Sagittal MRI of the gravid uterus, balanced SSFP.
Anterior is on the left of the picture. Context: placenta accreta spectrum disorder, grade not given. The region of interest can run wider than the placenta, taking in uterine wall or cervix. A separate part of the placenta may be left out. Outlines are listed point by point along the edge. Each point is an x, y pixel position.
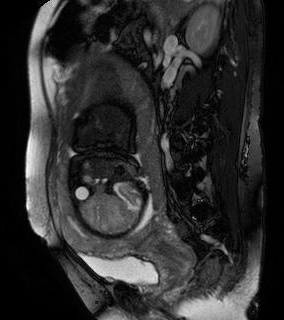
The placental region of interest spans about 70% of the picture's height. It takes up about 9% of the picture's area.
Placental region of interest: outline 114,57 130,64 148,84 157,124 166,218 179,239 195,251 191,267 174,277 135,255 104,258 83,253 62,236 55,180 63,154 70,206 80,225 90,233 125,240 140,233 151,216 152,188 137,148 137,110 104,58.